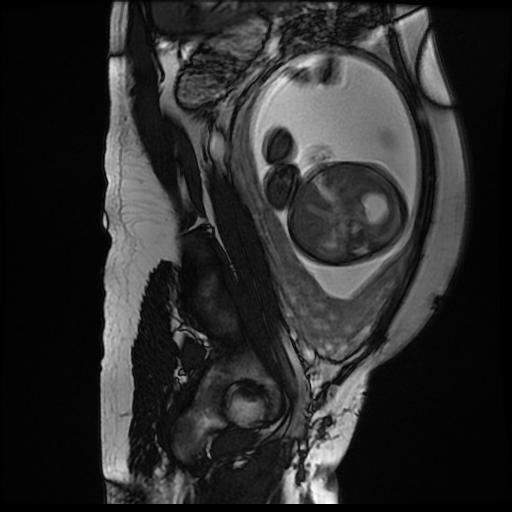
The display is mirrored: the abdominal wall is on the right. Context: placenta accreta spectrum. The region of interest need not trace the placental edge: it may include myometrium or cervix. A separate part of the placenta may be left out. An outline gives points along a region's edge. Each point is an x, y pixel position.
Sagittal MRI of a pregnant patient, balanced SSFP.
The region of interest for placenta accreta takes up about 4% of the picture's area.
{"region of interest for placenta accreta": "outline (245, 99) (231, 147) (234, 181) (270, 259) (288, 326) (314, 355) (333, 363) (344, 361) (361, 347) (382, 314) (389, 288) (407, 260) (410, 241) (384, 262) (373, 285) (347, 298) (333, 296) (300, 260) (263, 195) (245, 141)"}